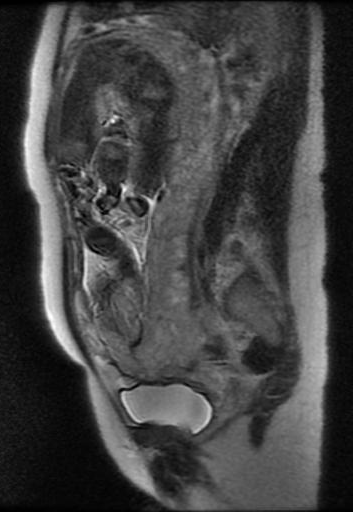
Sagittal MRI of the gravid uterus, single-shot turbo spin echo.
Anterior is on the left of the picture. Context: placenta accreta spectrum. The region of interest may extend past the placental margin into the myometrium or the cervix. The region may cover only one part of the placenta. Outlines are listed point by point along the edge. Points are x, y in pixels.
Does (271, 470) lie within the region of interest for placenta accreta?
No, it is outside.
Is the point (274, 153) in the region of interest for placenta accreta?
No, it is outside.
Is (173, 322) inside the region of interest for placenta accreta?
Yes.
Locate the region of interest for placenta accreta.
Region of interest for placenta accreta: outline (183, 186) (200, 189) (189, 267) (206, 328) (206, 356) (186, 374) (133, 380) (115, 364) (144, 340) (148, 241) (165, 191).